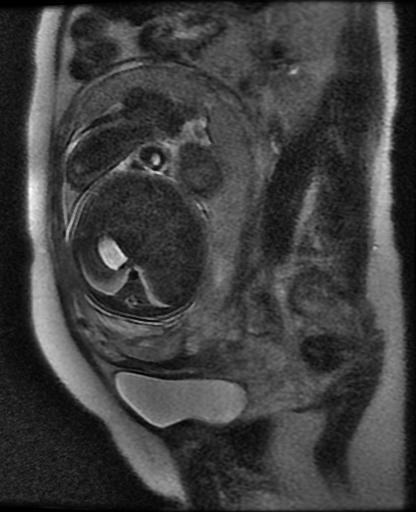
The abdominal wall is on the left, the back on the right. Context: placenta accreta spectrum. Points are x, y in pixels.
Sagittal MRI of a pregnant patient, single-shot fast spin echo.
Position of the maternal kidney: (318, 68).
Position of the paraspinal muscle: (352, 122).
Position of the placenta: (236, 184) and (221, 265).
Position of the iliopsoas muscle: (278, 221).
Position of the gluteal muscle: (351, 402).
Position of the maternal bladder: (223, 403).
Position of the subcutaneous fat: (371, 454).